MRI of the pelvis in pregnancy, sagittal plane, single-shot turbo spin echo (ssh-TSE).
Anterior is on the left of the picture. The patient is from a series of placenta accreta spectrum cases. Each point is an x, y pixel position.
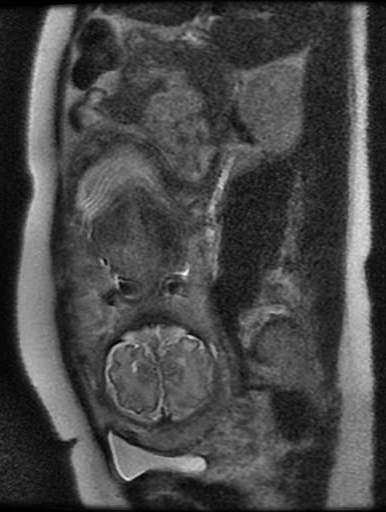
Position of the maternal bowel: (132, 61).
Position of the maternal kidney: (251, 113).
Position of the fetal trunk: (100, 181).
Position of the iliopsoas muscle: (253, 218).
Position of the paraspinal muscle: (320, 237).
Position of the placenta: (92, 297) and (87, 364).
Position of the gluteal muscle: (323, 399).
Position of the maternal bladder: (134, 463).